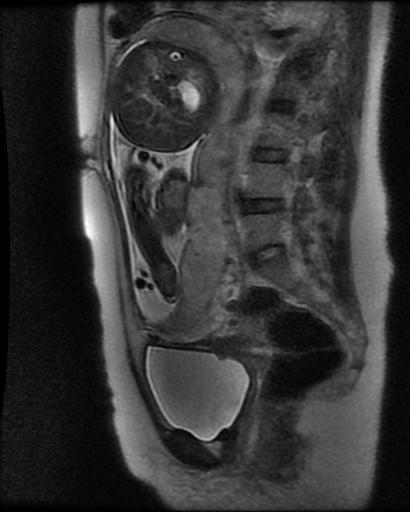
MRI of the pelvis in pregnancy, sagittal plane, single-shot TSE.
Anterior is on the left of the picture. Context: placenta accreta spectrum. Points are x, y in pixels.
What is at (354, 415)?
Subcutaneous fat.
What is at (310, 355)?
Rectum or sigmoid colon.
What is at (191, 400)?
Maternal bladder.
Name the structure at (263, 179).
Maternal vertebral body.
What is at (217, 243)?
Placenta.